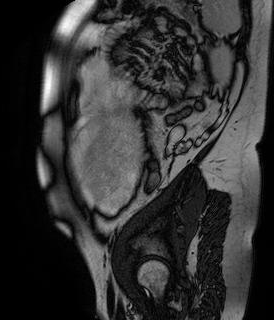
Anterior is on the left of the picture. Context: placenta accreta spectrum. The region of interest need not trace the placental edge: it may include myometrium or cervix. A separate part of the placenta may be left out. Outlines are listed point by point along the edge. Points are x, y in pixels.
Sagittal MRI of a pregnant patient, balanced SSFP, slices from one side toward the other.
Image 1: placenta accreta region of interest, outline (110, 115) (135, 118) (140, 137) (140, 163) (133, 193) (115, 214) (89, 204) (75, 171) (72, 150) (72, 143) (90, 118).
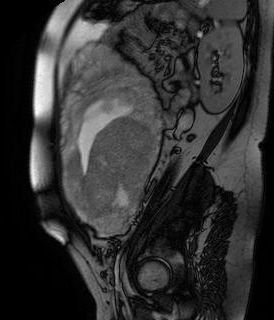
Image 2: region of interest, outline (129, 114) (155, 115) (161, 126) (158, 153) (130, 224) (123, 232) (101, 236) (79, 217) (69, 201) (63, 184) (64, 164) (77, 145) (85, 175) (97, 132).
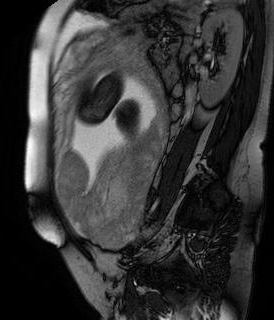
Image 3: region of interest, outline (166, 105) (166, 147) (150, 182) (139, 233) (119, 249) (103, 247) (75, 228) (60, 203) (55, 181) (62, 147) (76, 153) (86, 167) (82, 188) (87, 194) (94, 187) (107, 151) (140, 139).
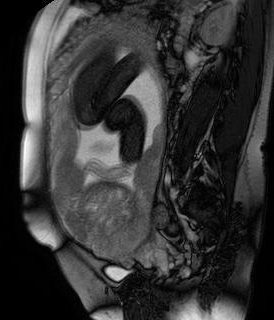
Image 4: region of interest, outline (68, 113) (75, 134) (75, 150) (70, 160) (81, 173) (74, 213) (85, 231) (104, 238) (126, 232) (134, 225) (138, 214) (138, 166) (153, 144) (155, 128) (159, 124) (164, 126) (164, 150) (150, 211) (153, 235) (132, 257) (97, 257) (74, 238) (55, 205) (49, 187) (49, 163) (55, 140).
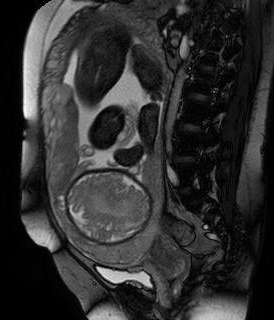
Image 5: region of interest, outline (69, 95) (77, 112) (76, 165) (59, 194) (64, 220) (87, 244) (122, 244) (139, 235) (148, 226) (154, 208) (152, 190) (143, 179) (144, 166) (162, 134) (163, 208) (159, 222) (163, 234) (188, 257) (188, 265) (177, 274) (160, 276) (148, 268) (105, 266) (81, 254) (62, 231) (47, 186) (47, 167) (51, 140).
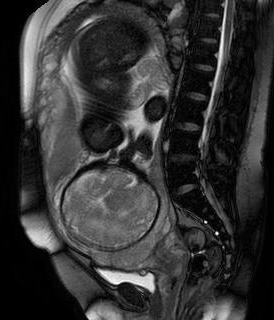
Image 6: region of interest, outline (69, 92) (79, 148) (73, 162) (53, 184) (63, 228) (75, 243) (87, 250) (107, 254) (129, 249) (142, 241) (153, 229) (160, 214) (161, 196) (151, 178) (151, 163) (160, 136) (163, 178) (174, 212) (173, 233) (187, 251) (175, 273) (162, 273) (154, 266) (124, 270) (104, 265) (61, 237) (50, 212) (42, 156) (55, 123) (59, 103).
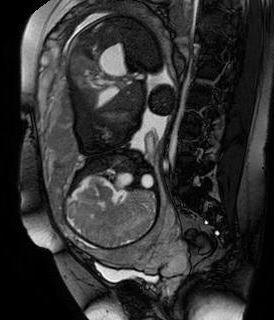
Image 7: region of interest, outline (65, 80) (71, 111) (69, 128) (76, 148) (70, 169) (62, 182) (60, 209) (66, 227) (77, 240) (97, 250) (115, 251) (139, 243) (154, 227) (161, 214) (162, 195) (155, 167) (154, 153) (162, 143) (159, 154) (161, 178) (166, 194) (179, 219) (173, 242) (158, 257) (123, 267) (109, 265) (87, 253) (70, 240) (61, 229) (46, 189) (43, 151) (45, 132).
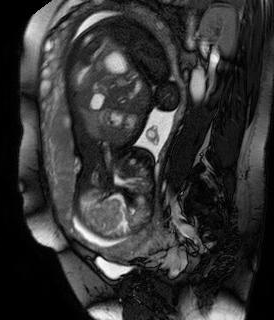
Image 8: region of interest, outline (58, 86) (63, 87) (63, 103) (73, 165) (68, 206) (71, 223) (77, 233) (89, 243) (102, 248) (114, 246) (145, 228) (156, 215) (158, 191) (161, 205) (161, 224) (155, 243) (147, 253) (127, 261) (101, 255) (80, 241) (63, 226) (52, 198) (42, 138) (50, 105).
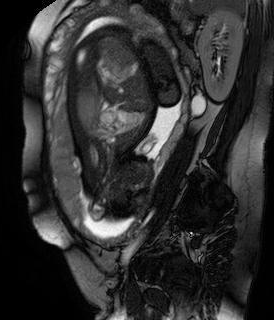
Image 9: region of interest, outline (65, 101) (82, 220) (96, 238) (104, 239) (116, 238) (131, 224) (124, 237) (113, 244) (100, 245) (87, 240) (74, 227) (60, 202) (52, 165) (51, 125) (58, 106).
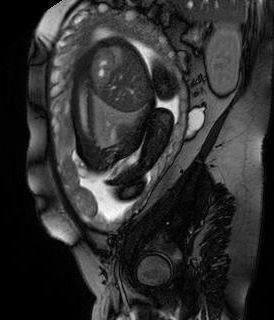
Image 10: region of interest, outline (67, 113) (72, 129) (71, 159) (78, 183) (94, 200) (96, 212) (103, 215) (106, 222) (116, 217) (118, 219) (118, 225) (109, 230) (93, 226) (85, 220) (69, 198) (57, 169) (54, 137) (59, 118).